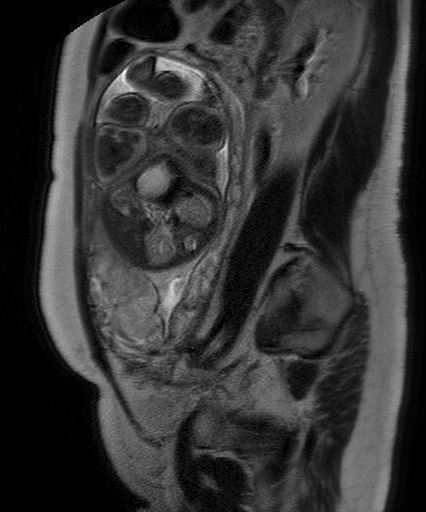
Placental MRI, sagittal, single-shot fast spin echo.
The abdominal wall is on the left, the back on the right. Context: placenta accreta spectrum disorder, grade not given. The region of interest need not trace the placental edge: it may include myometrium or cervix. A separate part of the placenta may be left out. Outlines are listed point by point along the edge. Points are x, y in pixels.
Position of the placenta accreta region of interest: outline (96, 213) (113, 252) (149, 283) (150, 303) (158, 312) (159, 332) (165, 337) (190, 277) (206, 259) (219, 259) (209, 292) (187, 320) (179, 356) (157, 370) (127, 361) (87, 304) (91, 226).
- The region spans about 30% of the picture's height.
- It takes up about 4% of the picture's area.